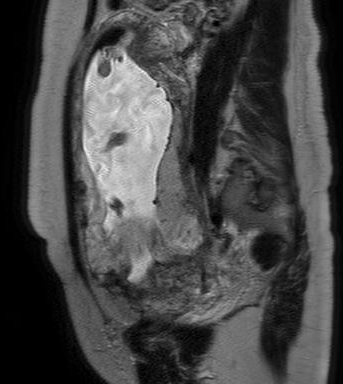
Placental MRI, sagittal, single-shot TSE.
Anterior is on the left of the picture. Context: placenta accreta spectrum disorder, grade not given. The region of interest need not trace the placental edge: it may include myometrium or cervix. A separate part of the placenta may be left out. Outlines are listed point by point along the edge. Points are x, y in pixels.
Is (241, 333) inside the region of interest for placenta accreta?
No, it lies outside the region.
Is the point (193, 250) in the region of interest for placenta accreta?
Yes.
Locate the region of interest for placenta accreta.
Region of interest for placenta accreta: outline 177,105 186,125 185,157 201,219 234,244 242,270 239,296 211,314 145,311 113,295 92,275 82,229 80,146 105,205 101,228 128,260 124,279 137,284 151,263 165,254 158,175.